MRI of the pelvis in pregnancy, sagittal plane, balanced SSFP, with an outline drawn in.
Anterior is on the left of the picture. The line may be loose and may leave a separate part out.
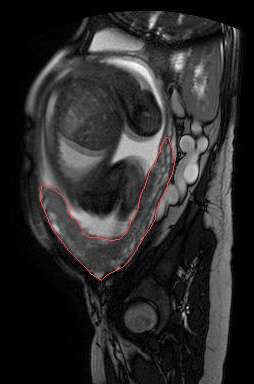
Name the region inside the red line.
The region of interest for placenta accreta. It spans about 35% of the picture's height. It fills about 5% of the picture.